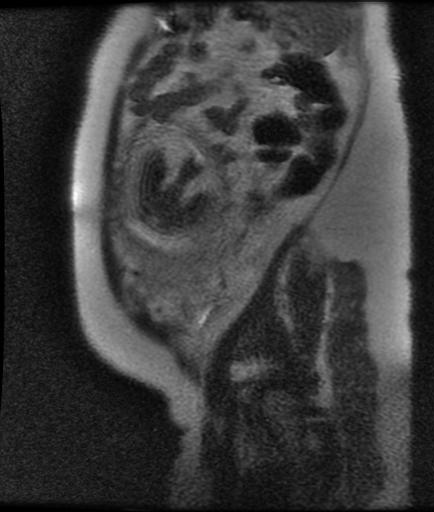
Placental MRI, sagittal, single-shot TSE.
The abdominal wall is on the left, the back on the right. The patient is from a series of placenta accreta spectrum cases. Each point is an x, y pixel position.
Position of the maternal bowel: (221, 42) and (304, 73).
Position of the subcutaneous fat: (343, 211).
Position of the gluteal muscle: (355, 424).